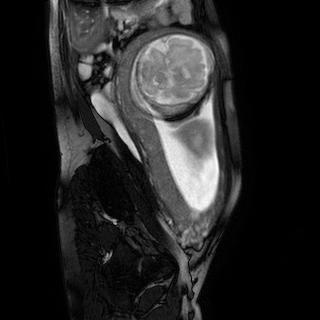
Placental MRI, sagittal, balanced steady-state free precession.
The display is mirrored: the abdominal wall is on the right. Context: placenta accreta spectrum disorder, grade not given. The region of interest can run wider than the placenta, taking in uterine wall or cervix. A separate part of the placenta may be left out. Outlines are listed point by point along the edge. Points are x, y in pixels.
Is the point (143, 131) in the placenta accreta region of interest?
Yes, it lies within the region.
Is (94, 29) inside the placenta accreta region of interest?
No, it lies outside the region.
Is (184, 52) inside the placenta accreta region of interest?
No, it lies outside the region.
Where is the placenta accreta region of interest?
Placenta accreta region of interest: outline 177,28 157,28 137,35 121,51 114,79 118,111 137,143 162,213 182,247 187,248 200,242 215,222 191,212 182,199 171,176 155,127 130,103 127,87 131,60 138,49 153,38 175,32.